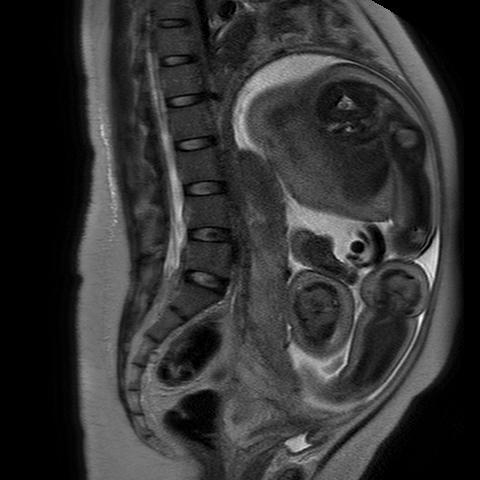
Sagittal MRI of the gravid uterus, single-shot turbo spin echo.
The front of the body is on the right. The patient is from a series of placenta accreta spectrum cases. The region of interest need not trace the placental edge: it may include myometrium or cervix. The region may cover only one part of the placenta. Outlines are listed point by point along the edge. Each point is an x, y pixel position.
Position of the region of interest for placenta accreta: outline 224,149 229,188 242,215 234,371 222,416 227,440 245,450 291,435 317,412 296,401 300,386 282,336 286,269 276,175 262,158.
Measurements: At its thickest the region measures about 25% of its long extent. It takes up about 7% of the picture's area.